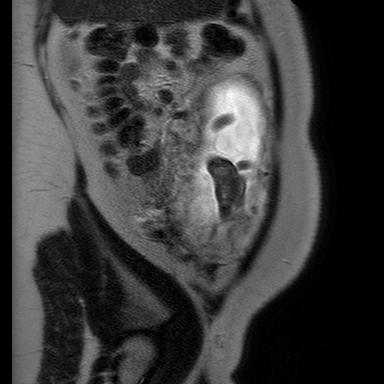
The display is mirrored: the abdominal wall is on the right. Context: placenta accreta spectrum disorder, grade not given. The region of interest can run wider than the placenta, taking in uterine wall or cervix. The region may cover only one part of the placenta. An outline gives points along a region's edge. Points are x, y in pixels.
Placental MRI, sagittal.
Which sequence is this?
Single-shot turbo spin echo.
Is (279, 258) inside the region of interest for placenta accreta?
No.
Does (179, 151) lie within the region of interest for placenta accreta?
Yes, it lies within the region.
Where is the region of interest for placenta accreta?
Region of interest for placenta accreta: outline 193,104 182,105 170,120 162,148 168,208 180,233 194,251 209,261 227,261 244,248 261,223 266,190 264,127 254,166 254,183 242,216 227,225 193,223 185,204 199,135 199,109.